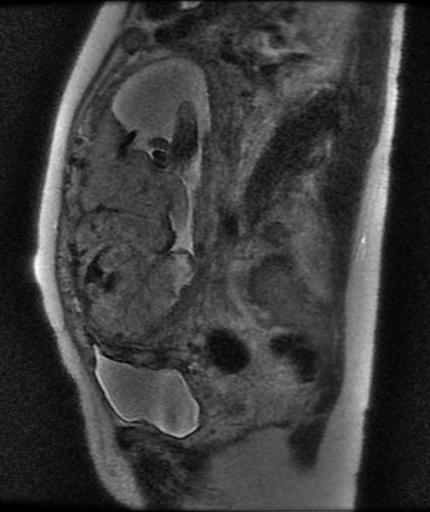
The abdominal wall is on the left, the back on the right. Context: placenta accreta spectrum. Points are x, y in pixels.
Sagittal MRI of a pregnant patient, single-shot fast spin echo.
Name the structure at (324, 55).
Maternal kidney.
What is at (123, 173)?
Placenta.
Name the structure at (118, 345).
Myometrium.
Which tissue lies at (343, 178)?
Paraspinal muscle.
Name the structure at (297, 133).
Iliopsoas muscle.